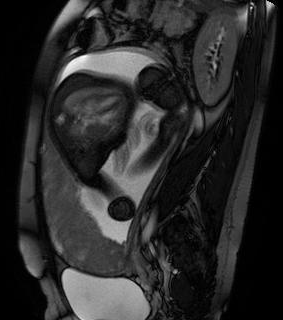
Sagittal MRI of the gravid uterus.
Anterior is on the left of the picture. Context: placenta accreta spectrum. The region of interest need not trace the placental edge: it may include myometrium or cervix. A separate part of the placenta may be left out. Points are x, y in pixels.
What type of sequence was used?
BTFE (balanced gradient echo).
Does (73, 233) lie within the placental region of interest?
Yes.
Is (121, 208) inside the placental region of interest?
No, it is outside.